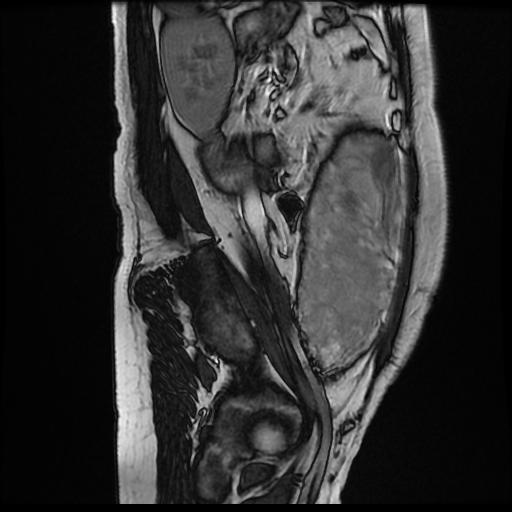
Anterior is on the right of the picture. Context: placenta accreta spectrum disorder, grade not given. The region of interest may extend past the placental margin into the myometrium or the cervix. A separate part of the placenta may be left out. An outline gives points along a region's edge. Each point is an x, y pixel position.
Sagittal MRI of the gravid uterus, balanced steady-state free precession, slices from one side toward the other.
Image 1: placental region of interest, outline (365, 136) (344, 136) (335, 146) (299, 252) (301, 328) (319, 371) (331, 375) (360, 358) (373, 340) (392, 281) (389, 228).
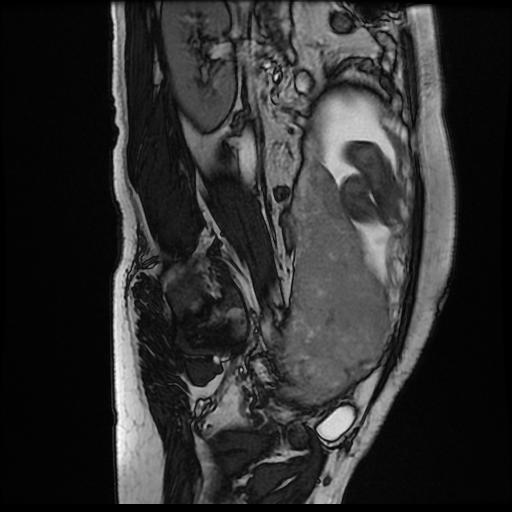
Image 2: region of interest, outline (307, 158) (294, 198) (298, 244) (283, 352) (297, 385) (328, 392) (371, 371) (394, 327) (332, 180).
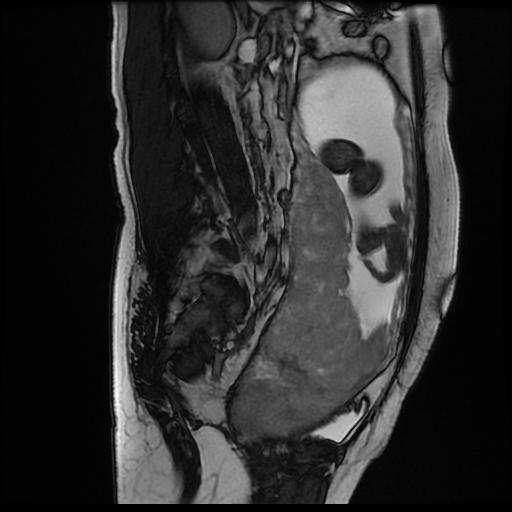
Image 3: region of interest, outline (317, 162) (296, 201) (285, 297) (254, 364) (229, 395) (232, 422) (243, 432) (285, 435) (322, 422) (386, 363) (386, 326) (360, 342) (355, 312) (337, 292) (346, 284) (349, 220) (331, 175).
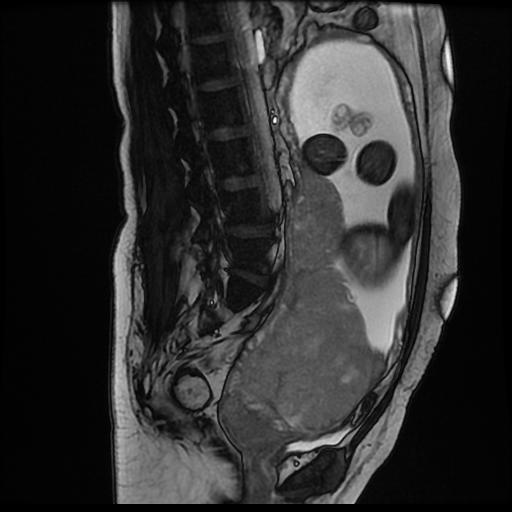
Image 4: region of interest, outline (290, 155) (286, 263) (276, 300) (240, 347) (219, 408) (226, 437) (244, 447) (313, 440) (336, 430) (384, 375) (384, 359) (369, 346) (361, 312) (333, 268) (341, 242) (338, 194).
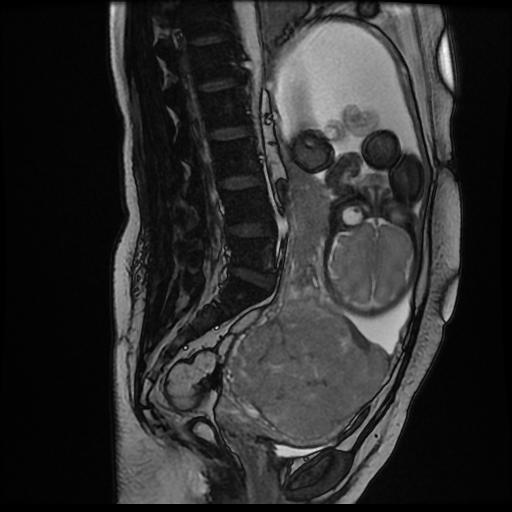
Image 5: region of interest, outline (284, 158) (289, 223) (280, 287) (230, 349) (217, 417) (241, 433) (303, 447) (334, 437) (380, 388) (390, 360) (327, 296) (319, 264) (325, 198).
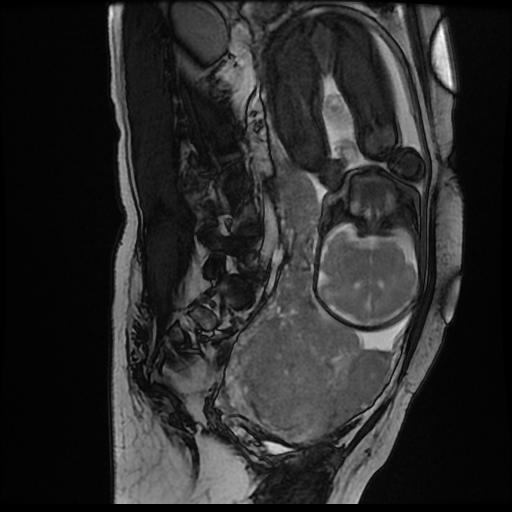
Image 6: region of interest, outline (280, 154) (272, 155) (285, 213) (285, 266) (264, 307) (237, 337) (229, 359) (229, 401) (236, 415) (269, 436) (303, 444) (369, 408) (391, 376) (393, 357) (391, 349) (364, 347) (311, 305) (314, 189).
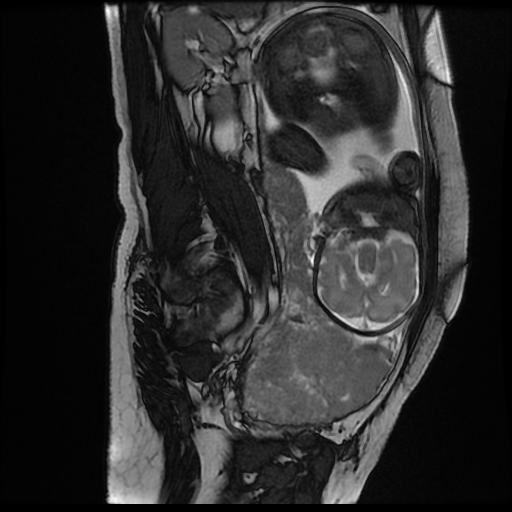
Image 7: region of interest, outline (264, 166) (280, 289) (277, 317) (246, 357) (240, 399) (245, 412) (265, 423) (328, 425) (374, 396) (395, 356) (358, 344) (319, 310) (306, 268) (306, 211) (297, 178).
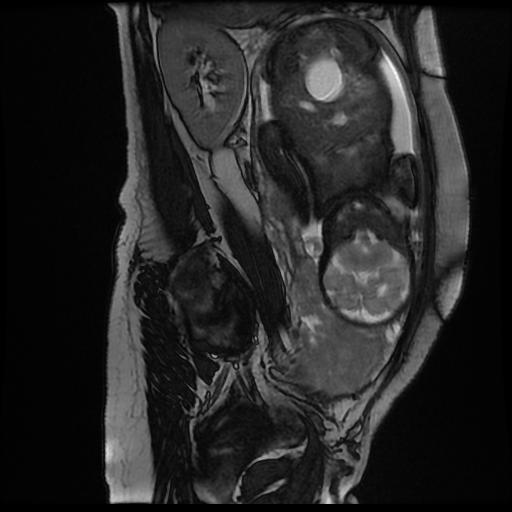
Image 8: region of interest, outline (260, 176) (267, 229) (290, 282) (298, 337) (298, 350) (285, 371) (288, 377) (325, 393) (351, 394) (368, 385) (381, 366) (385, 333) (382, 327) (348, 326) (321, 305) (288, 214).
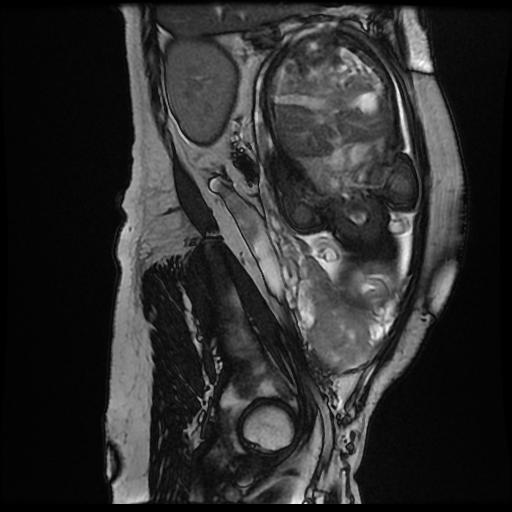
Image 9: region of interest, outline (297, 235) (299, 315) (320, 355) (336, 371) (350, 370) (376, 345) (372, 322) (342, 303).